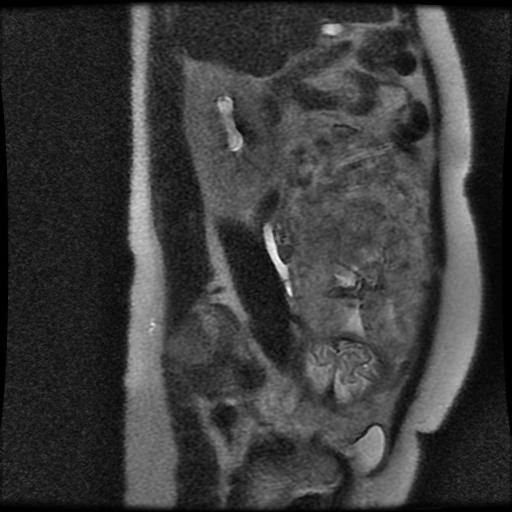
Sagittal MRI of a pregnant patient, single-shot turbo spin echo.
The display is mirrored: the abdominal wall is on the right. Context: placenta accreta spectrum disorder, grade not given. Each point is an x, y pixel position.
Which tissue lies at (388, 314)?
Placenta.
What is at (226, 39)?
Maternal liver.
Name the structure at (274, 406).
Iliopsoas muscle.
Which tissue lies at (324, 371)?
Fetal brain.
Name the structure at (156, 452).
Subcutaneous fat.